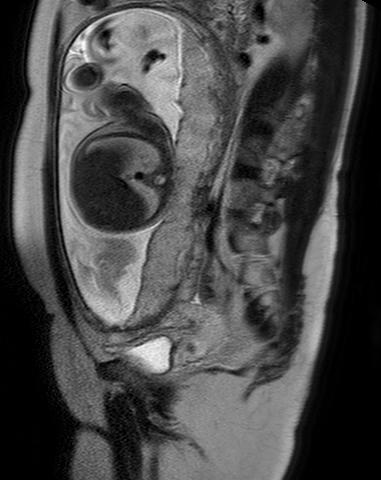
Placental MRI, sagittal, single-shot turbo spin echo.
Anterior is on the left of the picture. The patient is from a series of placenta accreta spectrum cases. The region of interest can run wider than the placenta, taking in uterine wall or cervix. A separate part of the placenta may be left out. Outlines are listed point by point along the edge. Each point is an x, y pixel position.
- The placenta accreta region of interest is at most about 15% as thick as it is long.
- It fills about 8% of the picture.
Placenta accreta region of interest: outline (186, 13) (207, 29) (224, 55) (234, 92) (228, 137) (204, 203) (202, 254) (189, 299) (202, 304) (202, 318) (187, 332) (157, 327) (129, 341) (126, 330) (137, 309) (149, 244) (178, 178).